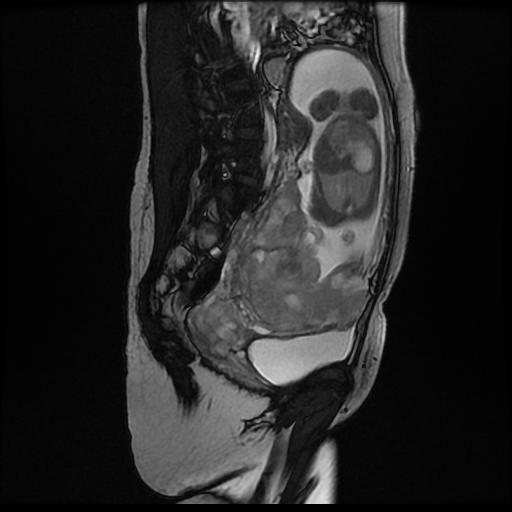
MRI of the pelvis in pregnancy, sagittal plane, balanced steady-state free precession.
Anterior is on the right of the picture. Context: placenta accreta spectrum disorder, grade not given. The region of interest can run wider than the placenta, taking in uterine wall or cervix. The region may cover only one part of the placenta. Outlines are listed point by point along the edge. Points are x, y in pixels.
- The placenta accreta region of interest is at most about 45% as thick as it is long.
Placenta accreta region of interest: outline 285,153 265,199 238,218 214,286 185,318 194,341 215,359 226,361 260,339 347,329 371,292 369,277 353,259 312,284 319,269 313,253 318,230 300,217 299,170.